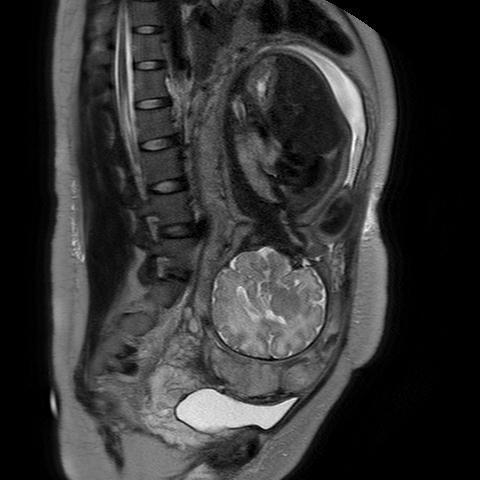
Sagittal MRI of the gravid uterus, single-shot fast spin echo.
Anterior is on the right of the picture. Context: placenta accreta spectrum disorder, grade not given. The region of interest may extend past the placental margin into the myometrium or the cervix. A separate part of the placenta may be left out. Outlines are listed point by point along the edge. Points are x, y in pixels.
Region of interest for placenta accreta: outline 215,72 204,89 193,142 196,184 210,235 201,255 194,293 167,345 167,369 175,385 186,392 209,386 247,401 276,401 302,391 321,377 334,356 343,327 343,274 333,285 325,331 306,354 293,361 265,363 216,345 207,325 206,292 227,232 227,219 215,163.
- The region spans about 70% of the picture's height.
- It fills about 6% of the picture.